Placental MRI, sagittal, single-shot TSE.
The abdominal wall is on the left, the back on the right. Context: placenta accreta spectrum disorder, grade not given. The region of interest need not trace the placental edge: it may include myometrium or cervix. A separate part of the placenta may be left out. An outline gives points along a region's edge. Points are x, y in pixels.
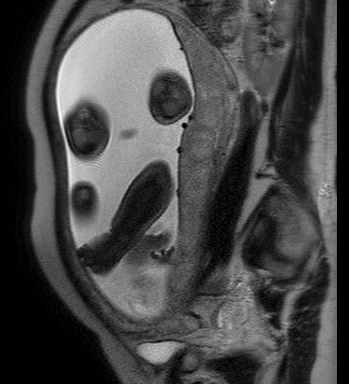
Position of the region of interest for placenta accreta: outline (174, 12) (221, 54) (235, 82) (239, 113) (237, 136) (207, 207) (199, 292) (170, 315) (166, 305) (178, 257) (180, 153) (183, 133) (197, 105) (193, 75) (170, 18).
The region takes up about 8% of the picture's area. At its thickest the region measures about 15% of its long extent.